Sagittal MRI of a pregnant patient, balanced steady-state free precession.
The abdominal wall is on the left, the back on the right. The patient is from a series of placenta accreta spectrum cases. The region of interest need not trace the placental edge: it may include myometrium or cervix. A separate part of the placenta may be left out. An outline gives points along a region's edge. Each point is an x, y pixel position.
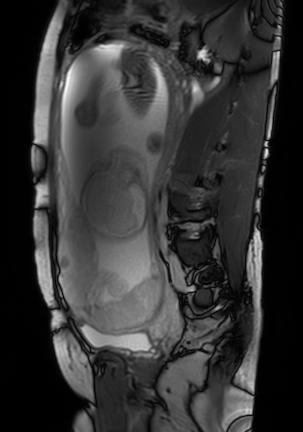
The placental region of interest takes up about 5% of the picture's area. From top to bottom the region covers roughly 30% of the picture.
Placental region of interest: outline 71,203 80,211 95,251 96,274 87,302 100,308 106,302 121,301 139,284 158,278 163,268 174,295 178,329 159,339 145,330 107,333 79,316 58,285 61,267 56,257.